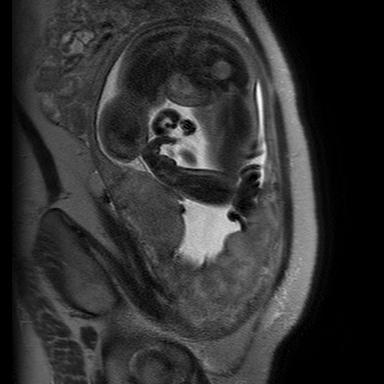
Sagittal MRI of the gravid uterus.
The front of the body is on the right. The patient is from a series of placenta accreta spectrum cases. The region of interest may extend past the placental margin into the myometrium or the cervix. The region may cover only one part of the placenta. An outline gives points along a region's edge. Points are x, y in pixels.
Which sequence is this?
Single-shot turbo spin echo.
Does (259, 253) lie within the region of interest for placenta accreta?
Yes, it is inside.
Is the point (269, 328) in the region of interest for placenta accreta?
No, it is outside.
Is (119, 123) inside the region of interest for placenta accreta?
No, it lies outside the region.
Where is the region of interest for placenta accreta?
Region of interest for placenta accreta: outline 102,162 95,162 118,212 176,296 190,332 219,334 245,320 268,292 281,265 284,221 276,197 266,189 250,226 233,236 210,271 196,273 174,260 181,217 167,190 141,172.